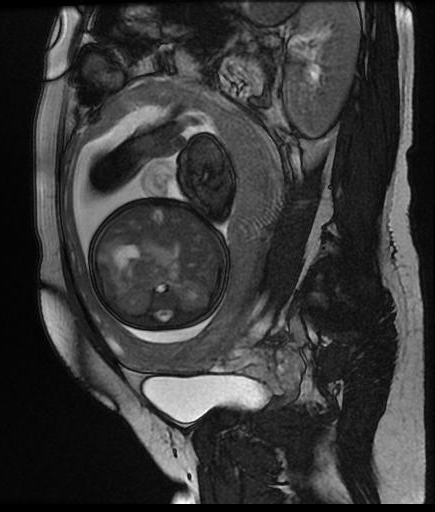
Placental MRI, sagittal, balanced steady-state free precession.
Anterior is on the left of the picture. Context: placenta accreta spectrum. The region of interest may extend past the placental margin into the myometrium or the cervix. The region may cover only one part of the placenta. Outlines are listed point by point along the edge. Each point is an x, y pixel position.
- The placental region of interest spans about 60% of the picture's height.
- At its thickest the region measures about 15% of its long extent.
Position of the placental region of interest: outline 155,73 194,80 251,112 269,134 283,173 278,224 250,308 215,365 186,375 138,370 122,356 115,326 142,341 172,345 196,338 216,319 230,281 229,235 236,196 237,165 227,144 200,110 140,104 108,130 76,147 104,103 135,79.